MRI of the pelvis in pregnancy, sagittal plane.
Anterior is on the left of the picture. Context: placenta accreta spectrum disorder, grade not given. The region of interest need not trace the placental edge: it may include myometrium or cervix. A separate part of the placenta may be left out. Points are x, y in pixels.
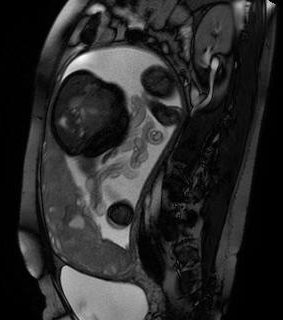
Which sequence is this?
Balanced SSFP.
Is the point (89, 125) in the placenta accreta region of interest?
No.
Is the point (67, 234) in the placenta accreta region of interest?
Yes, it lies within the region.
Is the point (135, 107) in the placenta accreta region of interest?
No.